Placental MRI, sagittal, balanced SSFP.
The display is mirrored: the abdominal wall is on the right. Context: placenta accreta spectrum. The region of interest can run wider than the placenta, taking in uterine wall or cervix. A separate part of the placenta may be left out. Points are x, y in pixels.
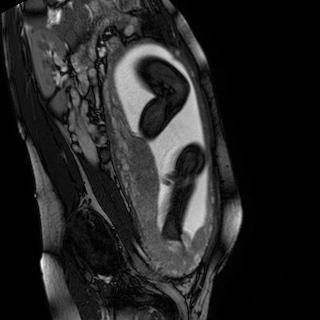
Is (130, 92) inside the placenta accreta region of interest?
No.
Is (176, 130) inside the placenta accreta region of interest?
No, it lies outside the region.
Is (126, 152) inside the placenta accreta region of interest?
Yes, it lies within the region.